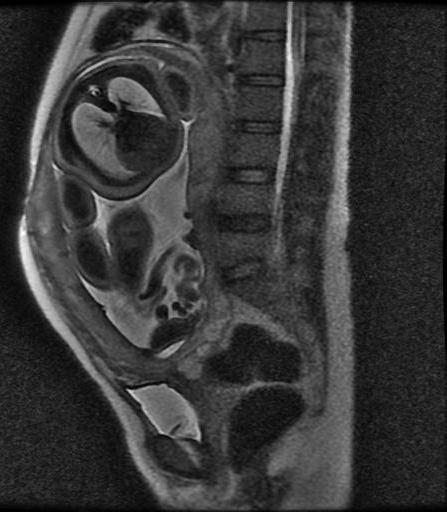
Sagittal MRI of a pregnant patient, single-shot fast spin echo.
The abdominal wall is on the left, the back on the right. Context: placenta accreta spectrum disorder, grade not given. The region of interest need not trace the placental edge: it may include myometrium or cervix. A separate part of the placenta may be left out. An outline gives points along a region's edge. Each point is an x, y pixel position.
Region of interest for placenta accreta: outline 203,118 220,125 219,171 210,217 216,266 228,308 215,342 197,364 198,379 209,388 209,402 193,400 163,382 129,387 118,379 39,261 30,222 37,182 48,166 71,263 85,290 113,327 139,350 159,359 170,356 200,327 208,310 208,294 200,287 204,257 188,194 193,176 191,131.
The region spans about 55% of the picture's height.